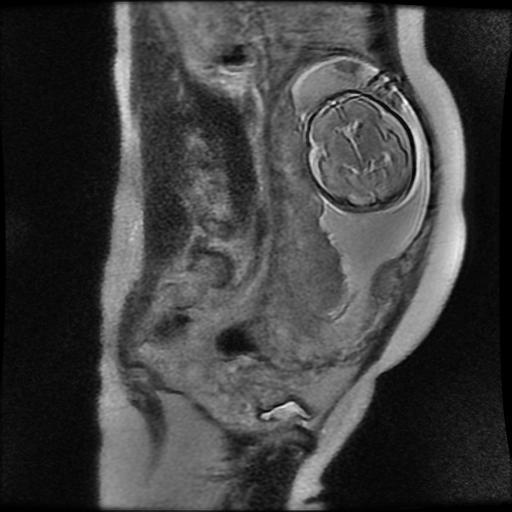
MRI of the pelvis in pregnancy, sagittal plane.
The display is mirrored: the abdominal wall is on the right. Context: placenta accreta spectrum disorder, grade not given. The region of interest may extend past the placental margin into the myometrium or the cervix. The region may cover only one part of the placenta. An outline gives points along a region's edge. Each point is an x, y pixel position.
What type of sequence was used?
Single-shot turbo spin echo.
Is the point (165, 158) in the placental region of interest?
No, it is outside.
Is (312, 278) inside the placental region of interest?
Yes, it is inside.
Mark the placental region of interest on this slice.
Placental region of interest: outline 279,90 265,128 272,247 259,339 280,366 323,365 351,358 376,339 415,261 410,253 393,254 348,310 322,318 337,302 341,273 321,234 320,202 301,165 288,95.